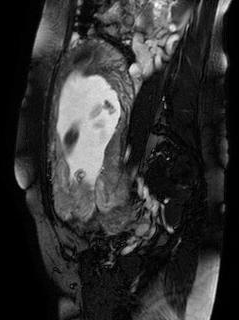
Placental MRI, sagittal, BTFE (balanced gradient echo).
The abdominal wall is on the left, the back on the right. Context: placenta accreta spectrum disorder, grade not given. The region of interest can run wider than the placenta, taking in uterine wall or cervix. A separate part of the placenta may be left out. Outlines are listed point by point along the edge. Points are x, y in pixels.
The placenta accreta region of interest fills about 7% of the picture.
Position of the placenta accreta region of interest: outline 124,109 121,161 130,182 133,218 117,233 101,231 98,224 94,229 81,233 70,228 58,216 52,200 48,133 53,130 57,135 67,164 67,176 79,184 83,181 94,186 104,163 105,150.